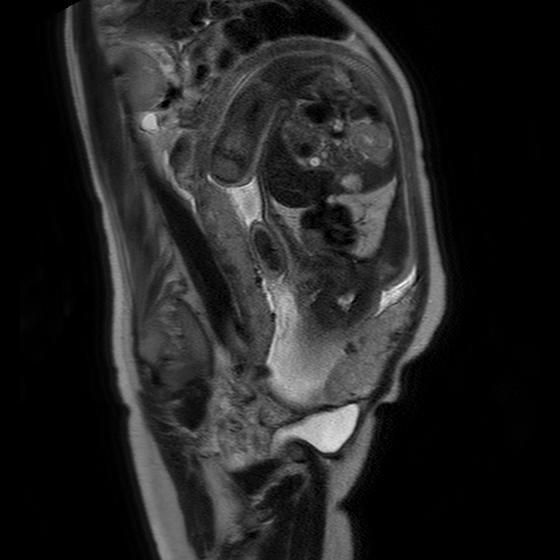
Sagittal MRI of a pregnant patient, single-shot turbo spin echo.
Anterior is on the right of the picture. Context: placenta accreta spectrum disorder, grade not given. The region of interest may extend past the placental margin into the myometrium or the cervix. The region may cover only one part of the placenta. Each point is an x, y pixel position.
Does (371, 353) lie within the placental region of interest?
Yes, it is inside.
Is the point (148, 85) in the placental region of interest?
No, it lies outside the region.